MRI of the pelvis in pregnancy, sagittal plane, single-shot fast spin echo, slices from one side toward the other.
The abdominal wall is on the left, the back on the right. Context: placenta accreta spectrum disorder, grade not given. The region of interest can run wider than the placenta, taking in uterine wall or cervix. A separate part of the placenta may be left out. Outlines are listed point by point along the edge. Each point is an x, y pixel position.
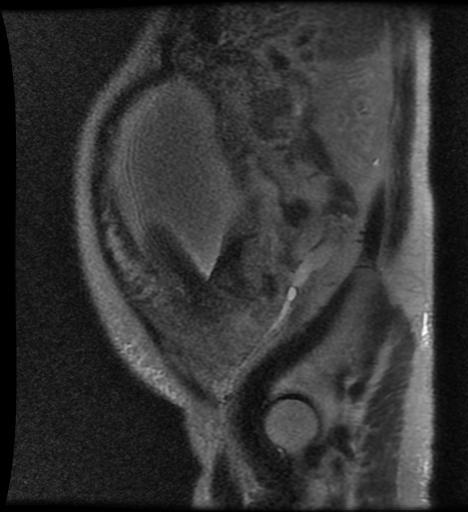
Image 1: placenta accreta region of interest, outline 283,213 291,260 273,317 242,363 222,376 188,372 138,300 161,297 204,321 232,316 248,300 252,245.
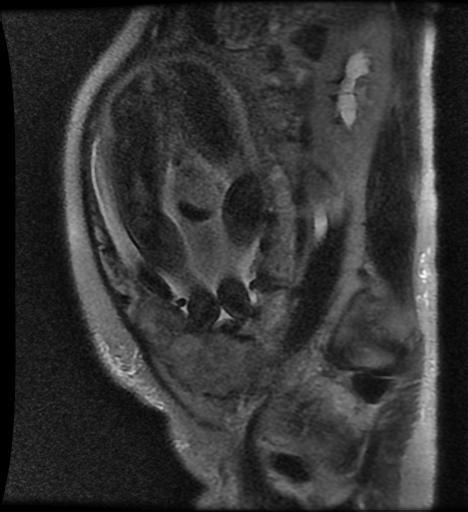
Image 2: region of interest, outline 276,162 285,182 294,242 274,372 265,384 239,398 203,396 172,380 125,289 154,296 173,307 185,317 186,333 243,337 252,324 252,311 261,299 261,281 267,271 272,243 268,183.
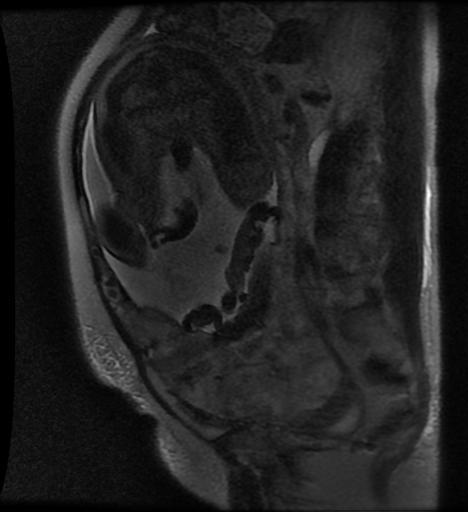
Image 3: region of interest, outline 285,211 304,291 354,380 352,408 338,421 309,429 192,419 143,355 110,291 181,328 226,344 243,342 267,314 272,255.
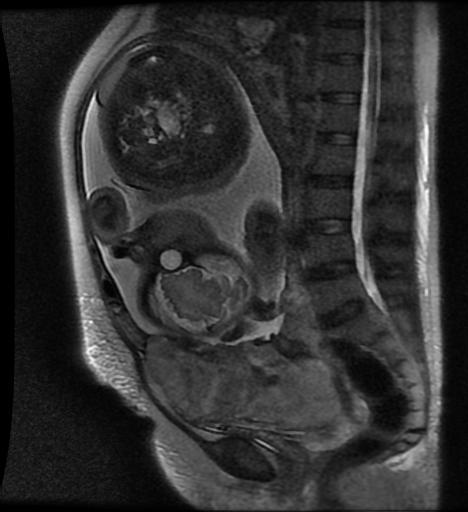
Image 4: region of interest, outline 293,258 337,373 358,398 360,415 345,445 308,447 279,433 200,425 175,412 151,380 148,338 214,346 274,338 285,317.
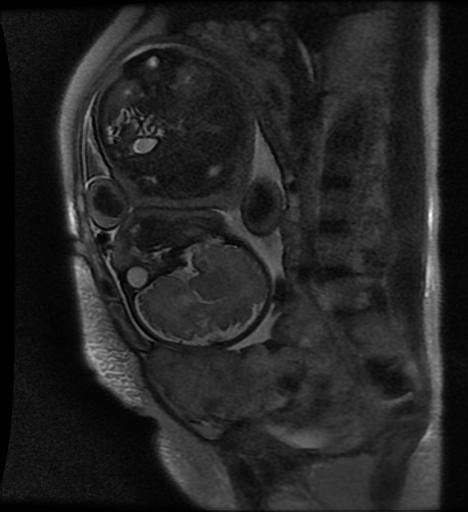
Image 5: region of interest, outline 289,270 308,285 350,367 367,424 334,430 237,417 222,424 185,411 157,385 146,364 150,350 200,354 260,345 283,315.
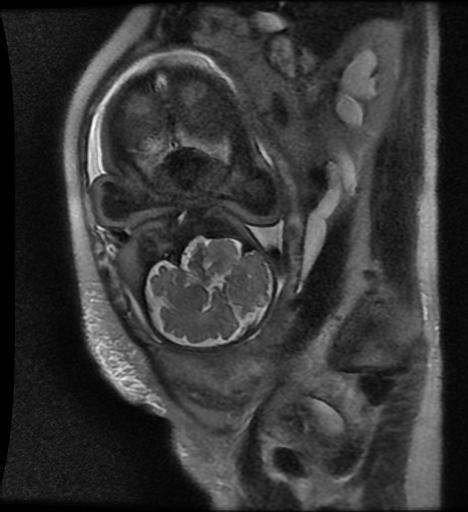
Image 6: region of interest, outline 290,280 295,294 294,328 279,359 258,378 244,403 210,403 160,375 159,349 165,346 201,353 233,349 253,340.